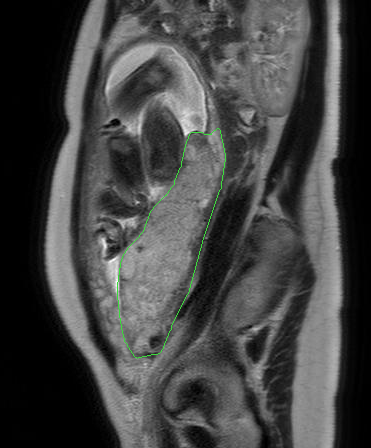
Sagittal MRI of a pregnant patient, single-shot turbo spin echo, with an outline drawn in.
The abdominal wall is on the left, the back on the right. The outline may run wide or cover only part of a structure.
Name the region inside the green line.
The region of interest for placenta accreta. It spans about 50% of the picture's height.